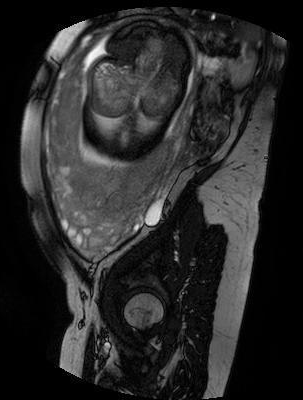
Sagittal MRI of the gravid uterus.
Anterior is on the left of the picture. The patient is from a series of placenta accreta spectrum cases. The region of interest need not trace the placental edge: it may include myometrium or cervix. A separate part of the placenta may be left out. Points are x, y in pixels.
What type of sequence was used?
BTFE (balanced gradient echo).
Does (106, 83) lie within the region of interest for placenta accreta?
No.
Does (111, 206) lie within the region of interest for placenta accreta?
Yes, it lies within the region.
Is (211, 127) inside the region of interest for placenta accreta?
No, it is outside.